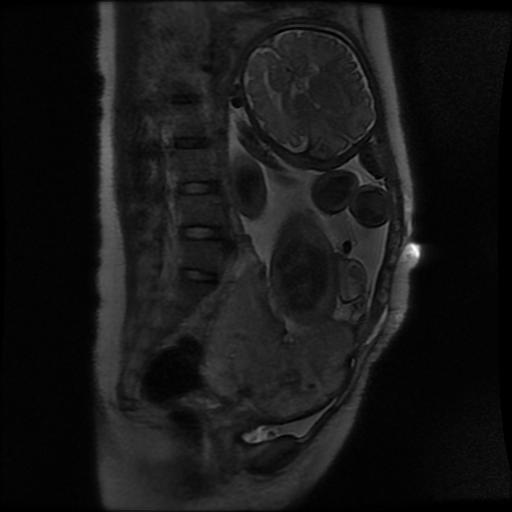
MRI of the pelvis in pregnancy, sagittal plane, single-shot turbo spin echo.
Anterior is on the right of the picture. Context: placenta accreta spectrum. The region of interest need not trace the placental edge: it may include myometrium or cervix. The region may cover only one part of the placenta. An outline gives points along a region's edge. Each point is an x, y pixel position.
{"placenta accreta region of interest": "outline (237, 225) (237, 256) (203, 336) (199, 378) (238, 413) (277, 423) (318, 409) (341, 390) (360, 356) (366, 317) (356, 324) (333, 318) (282, 347) (285, 330) (266, 314) (264, 283)"}
From top to bottom the region covers roughly 40% of the picture.